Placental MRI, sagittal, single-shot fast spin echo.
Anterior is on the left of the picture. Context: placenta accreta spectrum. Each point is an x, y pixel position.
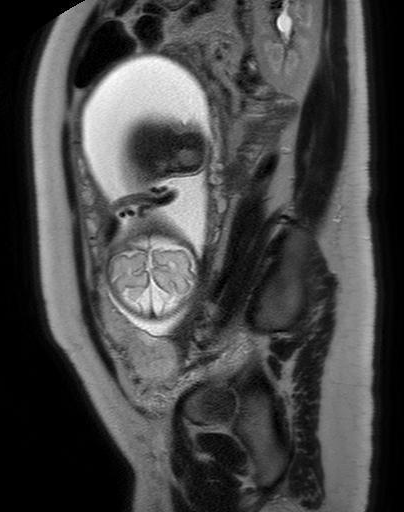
Amniotic fluid: (187, 212).
Fetal brain: (136, 270).
Hip bone: (290, 286).
Placenta: (128, 343).
Subcutaneous fat: (344, 370) and (337, 421).
Femoral head: (255, 413).
Gluteal muscle: (301, 470).
Hip or thigh muscle: (199, 478).